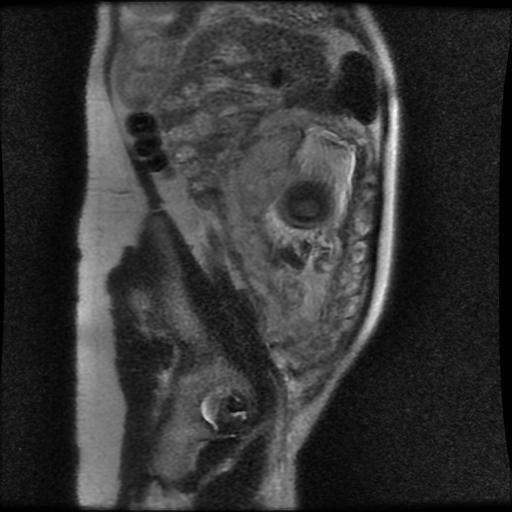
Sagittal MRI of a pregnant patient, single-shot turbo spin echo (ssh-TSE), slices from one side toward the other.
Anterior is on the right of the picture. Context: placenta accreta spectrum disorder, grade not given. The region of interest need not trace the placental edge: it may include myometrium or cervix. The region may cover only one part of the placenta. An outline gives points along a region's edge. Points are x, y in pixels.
Image 1: placenta accreta region of interest, outline 287,109 253,124 222,165 220,203 233,250 245,284 261,316 267,318 278,306 270,281 268,240 259,221 313,114.
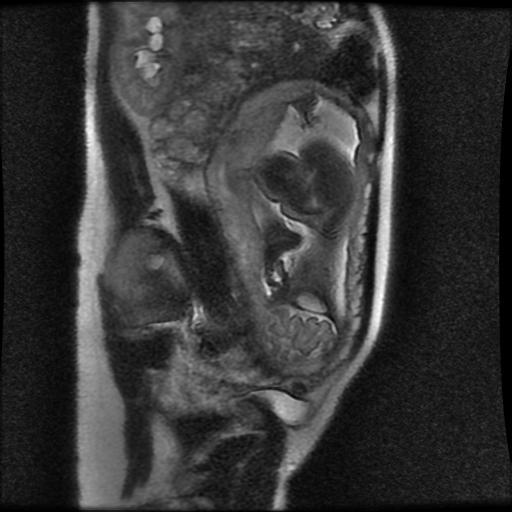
Image 2: region of interest, outline 303,79 263,87 241,105 222,134 205,172 244,295 254,341 261,326 265,300 258,276 260,244 245,202 245,176 253,157 272,138 285,103 309,94 310,85.
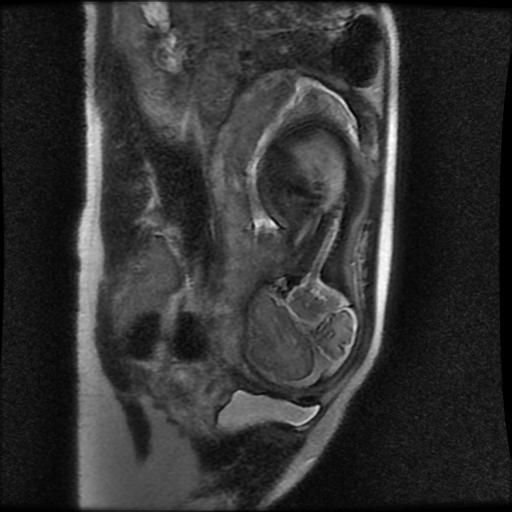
Image 3: region of interest, outline 292,69 273,69 254,76 230,103 215,140 207,182 217,224 205,302 222,366 244,387 236,338 251,273 253,240 243,189 252,148 292,91.
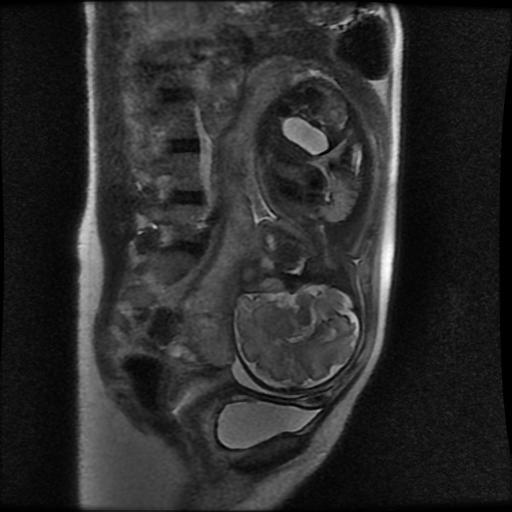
Image 4: region of interest, outline 283,55 260,61 248,71 238,108 219,142 221,230 212,259 183,300 187,332 206,367 188,361 170,367 165,399 178,425 198,414 212,396 241,391 230,364 228,330 249,233 245,160 255,117 302,66.
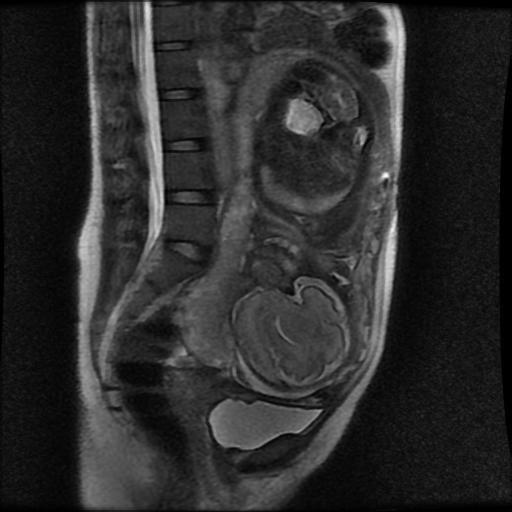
Image 5: region of interest, outline 291,50 261,55 249,66 233,99 236,161 217,252 207,272 186,286 180,324 204,369 170,368 165,375 172,403 184,410 200,410 228,394 232,386 233,336 226,316 250,220 248,152 252,124 267,88 305,53.
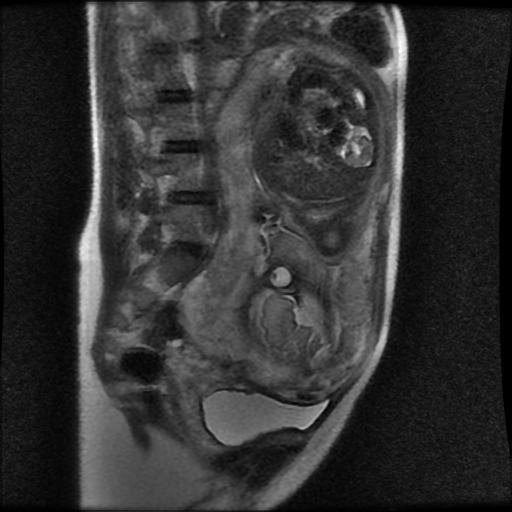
Image 6: region of interest, outline 274,45 252,54 221,107 217,154 225,206 218,249 180,297 188,335 213,364 247,380 235,318 253,247 248,139 255,103 282,47.
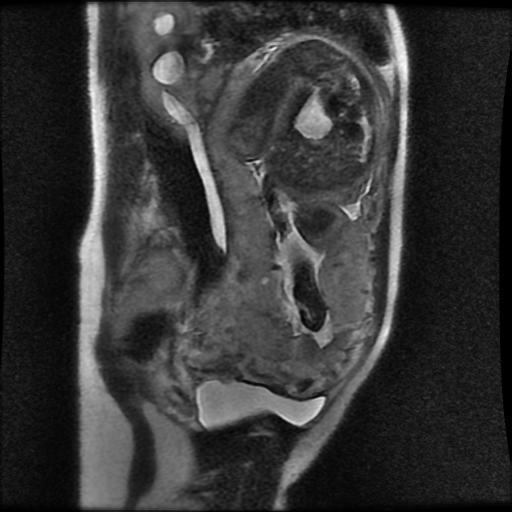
Image 7: region of interest, outline 254,53 234,68 206,135 226,215 228,253 220,279 200,307 209,341 239,377 303,400 333,385 361,355 380,301 380,245 372,229 360,219 354,221 349,243 321,266 319,279 334,325 329,343 324,350 308,336 293,336 275,292 268,226 258,190 244,167 221,147 223,127.
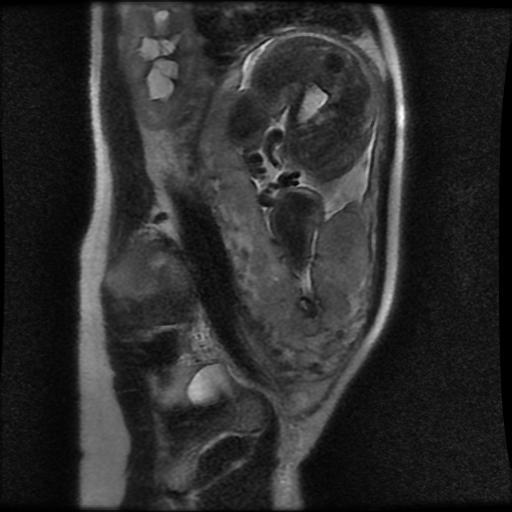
Image 8: region of interest, outline 233,66 206,105 194,159 224,244 238,328 254,361 277,382 321,378 337,367 360,331 375,269 376,229 359,205 320,226 311,279 319,313 300,316 297,284 223,137 221,113 241,75.
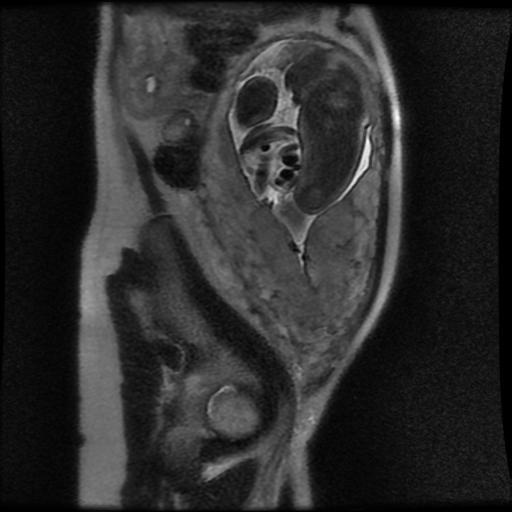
Image 9: region of interest, outline 229,86 217,97 206,129 199,191 208,220 279,341 301,355 319,352 341,331 368,285 384,202 382,177 376,166 368,170 314,221 302,277 287,230 252,195 236,163 225,124.
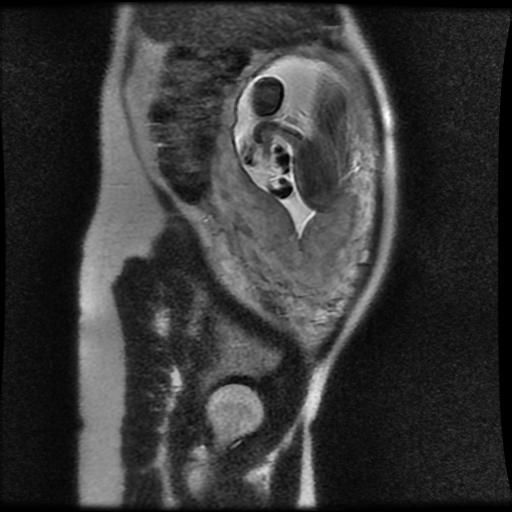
Image 10: region of interest, outline 219,118 206,200 242,274 258,302 286,323 331,318 353,291 375,240 374,164 359,165 346,179 333,211 314,214 300,248 286,211 238,165.